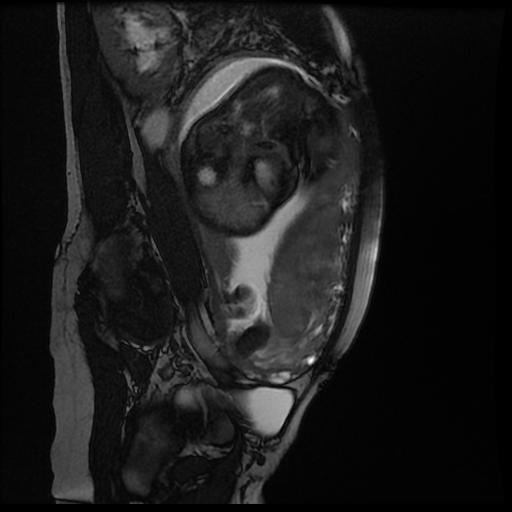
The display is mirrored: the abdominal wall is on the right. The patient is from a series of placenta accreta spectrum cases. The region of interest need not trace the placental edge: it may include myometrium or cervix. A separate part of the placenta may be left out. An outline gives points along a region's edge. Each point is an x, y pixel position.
Placental MRI, sagittal, BTFE (balanced gradient echo).
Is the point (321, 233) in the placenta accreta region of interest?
Yes.
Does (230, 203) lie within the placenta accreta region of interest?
No, it lies outside the region.
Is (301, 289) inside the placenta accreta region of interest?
Yes.
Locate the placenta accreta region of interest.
Placenta accreta region of interest: outline 344,115 335,170 285,231 274,262 268,283 276,327 246,358 227,330 240,369 269,383 308,369 337,319 358,166 358,135.